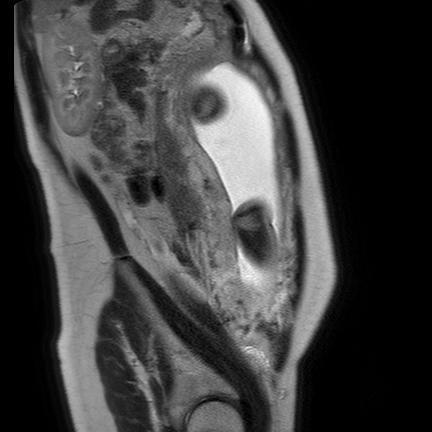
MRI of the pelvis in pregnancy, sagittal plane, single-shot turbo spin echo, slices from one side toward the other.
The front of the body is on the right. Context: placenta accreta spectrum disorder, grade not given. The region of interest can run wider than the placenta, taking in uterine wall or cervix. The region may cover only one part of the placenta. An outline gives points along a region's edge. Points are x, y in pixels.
Image 1: placenta accreta region of interest, outline (181, 142) (158, 151) (162, 177) (210, 300) (231, 331) (274, 335) (290, 316) (288, 287) (250, 291) (243, 285) (229, 226) (229, 199) (217, 170) (201, 149).
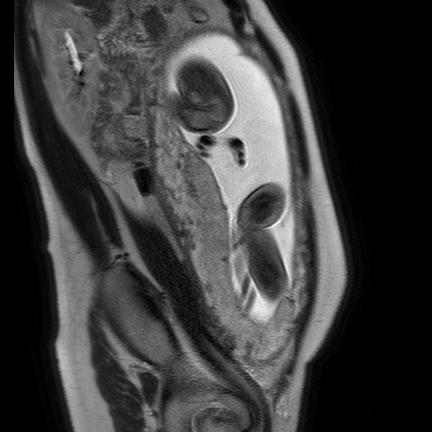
Image 2: region of interest, outline (171, 149) (153, 153) (156, 178) (215, 330) (234, 356) (262, 364) (282, 348) (292, 322) (305, 311) (308, 295) (288, 296) (266, 325) (248, 319) (231, 292) (227, 216) (209, 168) (196, 154).
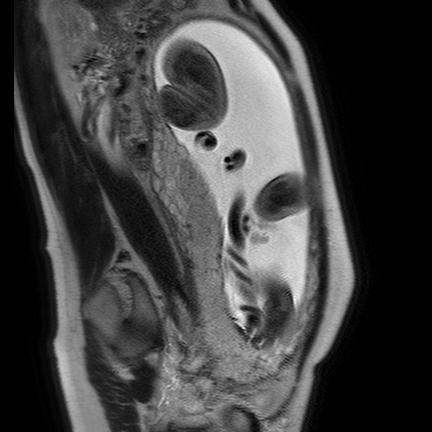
Image 3: region of interest, outline (159, 136) (152, 137) (156, 193) (174, 218) (197, 314) (197, 330) (189, 353) (191, 371) (205, 369) (219, 385) (238, 385) (265, 377) (286, 357) (258, 348) (230, 317) (221, 288) (221, 244) (214, 199) (188, 160).
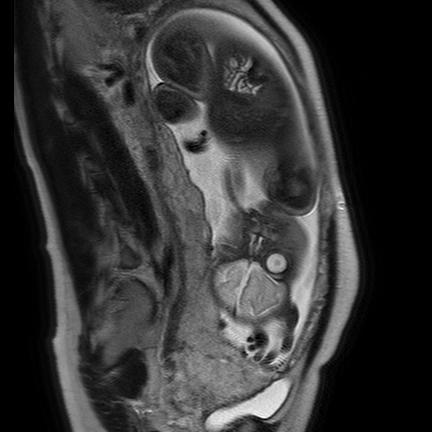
Image 4: region of interest, outline (163, 124) (157, 125) (161, 150) (159, 198) (178, 235) (182, 260) (181, 295) (169, 344) (166, 403) (175, 412) (193, 415) (232, 406) (254, 395) (277, 379) (280, 371) (251, 363) (218, 335) (219, 310) (207, 290) (210, 229) (203, 218) (201, 191) (187, 180) (178, 149).
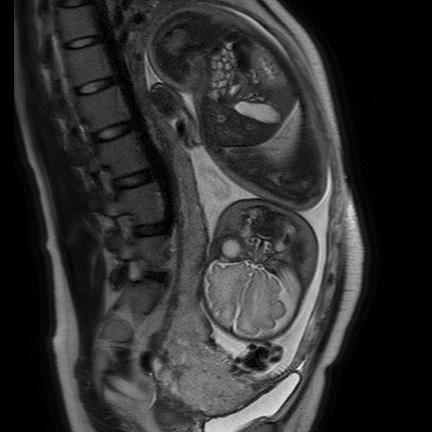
Image 5: region of interest, outline (159, 117) (158, 128) (179, 175) (180, 247) (170, 316) (152, 362) (159, 394) (156, 419) (199, 422) (246, 406) (294, 369) (274, 382) (256, 384) (235, 373) (210, 342) (209, 324) (196, 302) (208, 237) (186, 153).
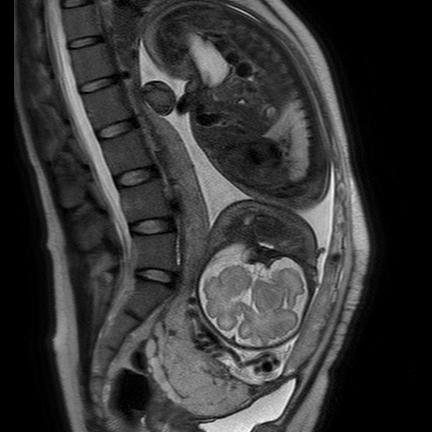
Image 6: region of interest, outline (153, 115) (152, 135) (180, 205) (183, 274) (176, 295) (150, 338) (147, 362) (152, 395) (147, 415) (152, 420) (188, 422) (219, 417) (257, 399) (291, 376) (308, 359) (332, 311) (341, 274) (333, 256) (302, 336) (285, 371) (275, 381) (238, 382) (223, 364) (195, 347) (185, 309) (193, 271) (207, 234) (205, 208) (181, 139) (169, 124).
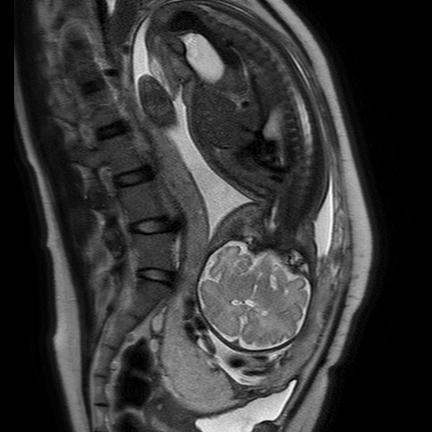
Image 7: region of interest, outline (145, 124) (159, 169) (183, 215) (181, 263) (174, 294) (152, 323) (156, 384) (145, 416) (153, 421) (190, 421) (273, 392) (291, 381) (329, 316) (333, 306) (333, 276) (328, 259) (325, 260) (315, 311) (300, 340) (269, 379) (256, 386) (237, 385) (217, 369) (185, 328) (185, 302) (205, 246) (206, 209) (173, 141) (157, 127).
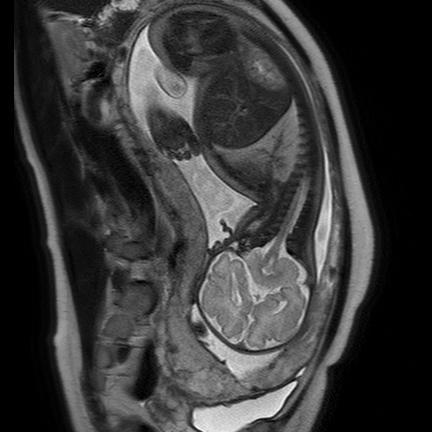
Image 8: region of interest, outline (149, 145) (146, 157) (155, 181) (180, 220) (180, 247) (171, 294) (157, 336) (160, 380) (149, 397) (148, 407) (160, 416) (181, 418) (200, 405) (251, 399) (286, 383) (307, 362) (323, 328) (333, 289) (327, 265) (308, 320) (280, 365) (255, 370) (244, 378) (231, 376) (201, 348) (190, 324) (204, 249) (204, 221) (198, 204) (182, 174).
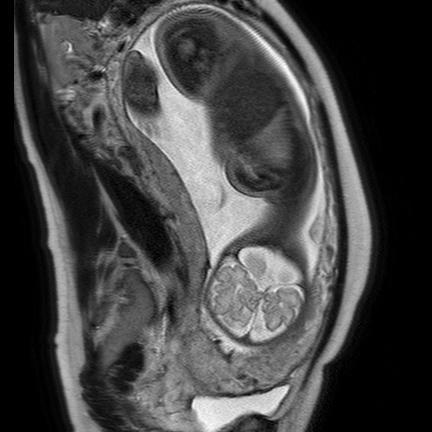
Image 9: region of interest, outline (128, 128) (126, 139) (140, 162) (141, 177) (162, 210) (186, 268) (177, 324) (160, 370) (162, 392) (173, 398) (239, 393) (268, 388) (286, 380) (319, 332) (334, 282) (331, 257) (326, 250) (317, 264) (315, 281) (296, 327) (283, 339) (251, 356) (221, 353) (196, 326) (200, 285) (208, 262) (187, 190) (166, 157).
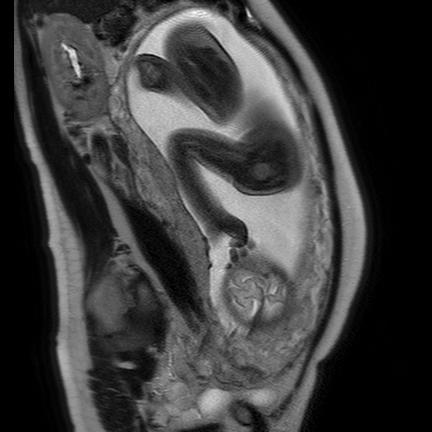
Image 10: region of interest, outline (144, 135) (138, 162) (138, 184) (145, 202) (160, 214) (171, 230) (194, 277) (203, 304) (203, 321) (197, 344) (203, 373) (219, 384) (257, 388) (279, 376) (303, 351) (313, 328) (313, 243) (294, 308) (285, 323) (245, 335) (231, 335) (224, 331) (209, 297) (206, 243) (183, 208) (174, 188) (169, 166).
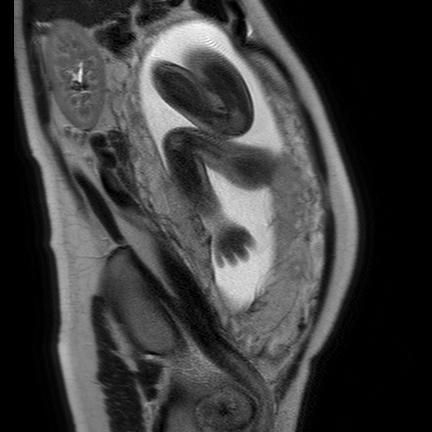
Image 11: region of interest, outline (290, 155) (281, 157) (274, 188) (272, 286) (264, 303) (238, 317) (228, 312) (212, 282) (208, 237) (189, 206) (162, 169) (134, 159) (144, 204) (205, 290) (220, 331) (248, 355) (274, 356) (294, 342) (312, 314) (323, 279) (328, 233) (323, 194).
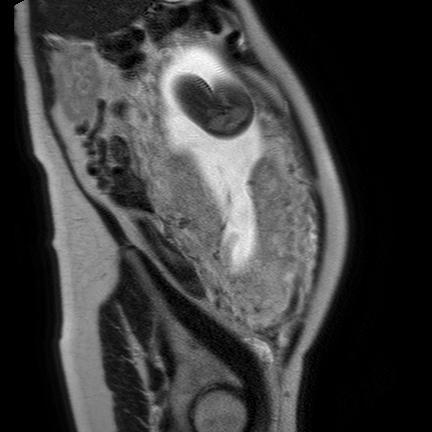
Image 12: region of interest, outline (266, 159) (259, 159) (252, 183) (259, 223) (255, 260) (236, 277) (220, 272) (224, 217) (195, 166) (173, 160) (151, 168) (145, 177) (169, 231) (198, 267) (220, 309) (242, 324) (264, 327) (300, 304) (317, 260) (315, 203) (287, 167).